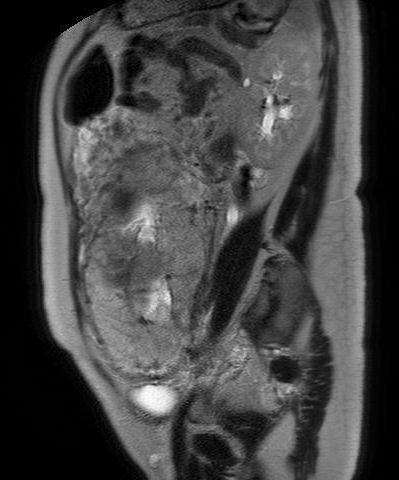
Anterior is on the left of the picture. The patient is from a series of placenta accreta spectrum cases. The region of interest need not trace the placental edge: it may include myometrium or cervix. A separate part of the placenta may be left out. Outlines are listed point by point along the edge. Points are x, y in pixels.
Placental MRI, sagittal, single-shot TSE.
Position of the placenta accreta region of interest: outline 171,132 187,146 203,177 214,209 212,227 190,307 190,336 180,356 152,375 126,373 102,358 88,332 79,297 82,242 101,209 114,232 109,287 127,298 144,295 144,310 166,314 151,201 130,148.
Measurements: The region spans about 50% of the picture's height. It takes up about 9% of the picture's area.